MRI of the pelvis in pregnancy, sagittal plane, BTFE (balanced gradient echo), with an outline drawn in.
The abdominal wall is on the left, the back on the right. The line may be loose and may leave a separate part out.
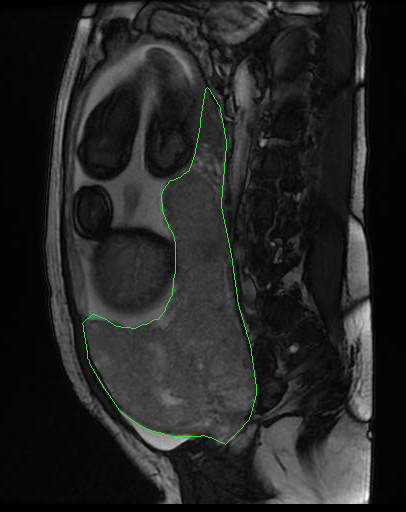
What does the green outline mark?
The placenta accreta region of interest. It fills about 13% of the picture. From top to bottom the region covers roughly 70% of the picture.